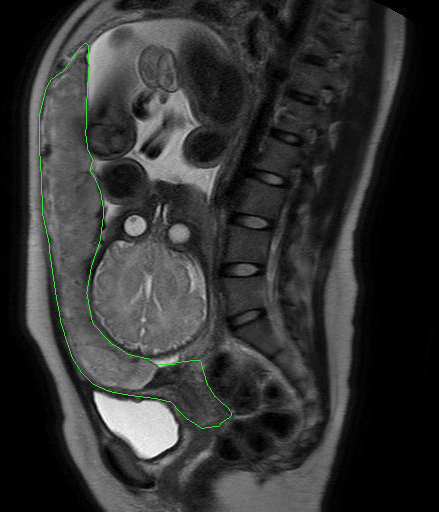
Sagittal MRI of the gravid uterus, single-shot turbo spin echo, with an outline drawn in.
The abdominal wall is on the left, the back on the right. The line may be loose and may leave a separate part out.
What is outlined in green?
The region of interest for placenta accreta. From top to bottom the region covers roughly 75% of the picture. It is at most about 15% as thick as it is long.